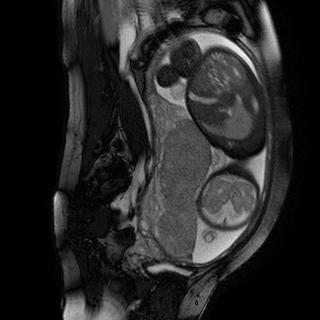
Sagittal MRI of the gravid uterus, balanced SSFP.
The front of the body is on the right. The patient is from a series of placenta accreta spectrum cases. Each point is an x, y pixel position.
Position of the paraspinal muscle: (105, 55) and (108, 98).
Position of the fetal limb: (183, 59).
Position of the fetal trunk: (203, 84) and (203, 114).
Position of the iliopsoas muscle: (131, 121).
Position of the placenta: (162, 171).
Position of the myometrium: (151, 200).
Position of the amniotic fluid: (223, 240).